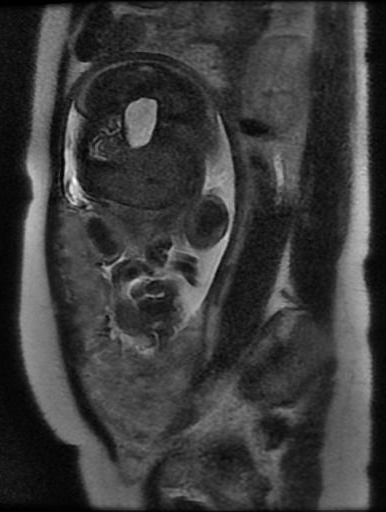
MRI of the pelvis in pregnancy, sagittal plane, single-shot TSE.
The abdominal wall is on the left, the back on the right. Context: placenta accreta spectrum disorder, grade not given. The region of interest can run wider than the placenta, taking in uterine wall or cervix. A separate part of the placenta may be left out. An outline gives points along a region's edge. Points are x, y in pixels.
Position of the region of interest for placenta accreta: outline (62, 196) (90, 268) (103, 285) (103, 316) (120, 343) (163, 353) (210, 305) (205, 343) (188, 402) (164, 434) (131, 433) (112, 423) (79, 371) (58, 274) (55, 233).
Measurements: From top to bottom the region covers roughly 45% of the picture.